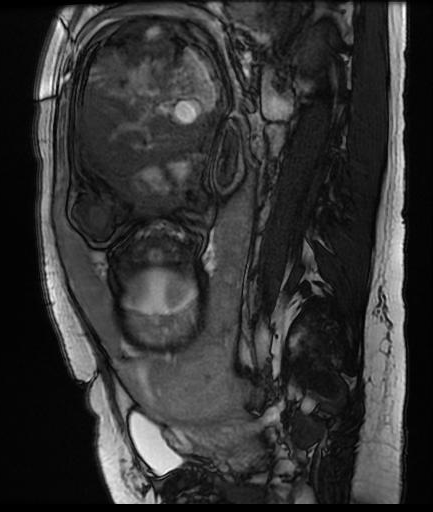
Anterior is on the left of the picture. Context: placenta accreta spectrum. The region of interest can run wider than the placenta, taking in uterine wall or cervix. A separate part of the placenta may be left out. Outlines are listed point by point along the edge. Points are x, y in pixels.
Sagittal MRI of the gravid uterus.
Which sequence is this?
Balanced steady-state free precession.
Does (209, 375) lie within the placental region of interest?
Yes, it lies within the region.
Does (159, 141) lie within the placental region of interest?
No, it lies outside the region.
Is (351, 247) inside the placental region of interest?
No.
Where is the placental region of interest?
Placental region of interest: outline (251, 171) (237, 331) (242, 431) (223, 446) (187, 449) (173, 445) (133, 402) (100, 347) (66, 277) (55, 206) (63, 173) (69, 186) (66, 219) (102, 276) (118, 350) (131, 363) (174, 362) (198, 348) (214, 276) (213, 237).